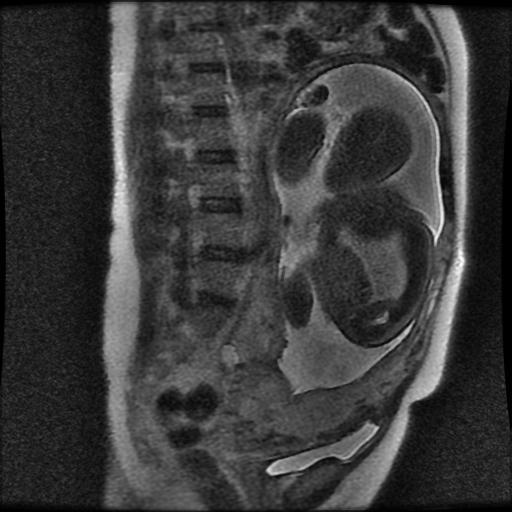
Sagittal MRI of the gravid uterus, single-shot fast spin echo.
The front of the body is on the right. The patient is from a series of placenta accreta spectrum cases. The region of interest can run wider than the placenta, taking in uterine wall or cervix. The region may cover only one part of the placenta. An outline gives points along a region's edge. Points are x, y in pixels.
The placental region of interest spans about 50% of the picture's height.
Placental region of interest: outline 271,189 256,219 257,262 219,364 220,407 214,426 217,441 263,454 325,444 387,410 406,387 423,343 442,245 433,260 418,315 383,360 338,387 297,394 278,372 277,212.